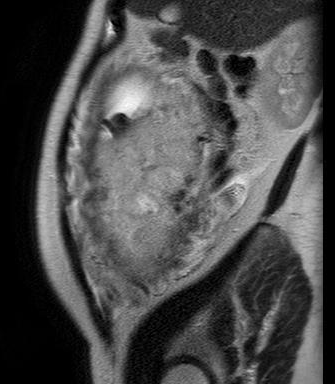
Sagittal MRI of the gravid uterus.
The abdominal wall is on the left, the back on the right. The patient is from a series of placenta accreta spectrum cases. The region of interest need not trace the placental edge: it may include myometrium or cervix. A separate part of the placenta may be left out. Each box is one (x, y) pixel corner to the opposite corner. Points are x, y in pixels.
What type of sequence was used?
Single-shot fast spin echo.
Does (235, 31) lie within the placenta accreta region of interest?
No.
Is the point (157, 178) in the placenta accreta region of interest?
Yes, it lies within the region.
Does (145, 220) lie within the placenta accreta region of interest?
Yes, it is inside.
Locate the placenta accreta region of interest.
Placenta accreta region of interest: box (70, 87) to (210, 290).